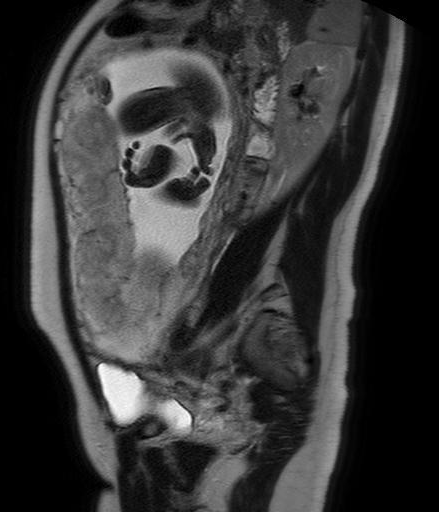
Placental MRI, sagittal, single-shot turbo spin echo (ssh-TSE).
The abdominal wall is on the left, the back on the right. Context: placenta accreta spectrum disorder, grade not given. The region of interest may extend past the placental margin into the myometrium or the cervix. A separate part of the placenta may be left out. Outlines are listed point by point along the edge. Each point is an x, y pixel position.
- From top to bottom the placenta accreta region of interest covers roughly 55% of the picture.
Position of the placenta accreta region of interest: outline 92,84 114,135 133,277 143,289 174,271 200,233 224,175 227,184 204,282 165,333 156,366 139,369 94,354 76,328 54,129.